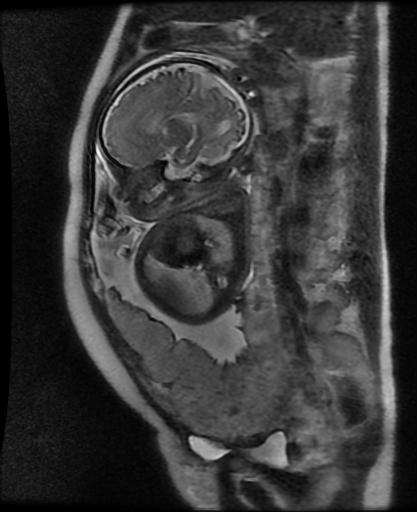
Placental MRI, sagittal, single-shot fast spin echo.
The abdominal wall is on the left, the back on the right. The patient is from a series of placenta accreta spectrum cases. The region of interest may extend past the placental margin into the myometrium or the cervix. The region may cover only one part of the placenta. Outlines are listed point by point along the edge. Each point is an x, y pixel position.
From top to bottom the region of interest for placenta accreta covers roughly 60% of the picture.
Region of interest for placenta accreta: outline 265,149 271,241 296,375 283,420 266,442 243,448 197,432 165,406 118,336 105,295 106,283 123,303 144,306 174,345 200,347 215,364 234,367 250,345 244,302 255,274 253,168.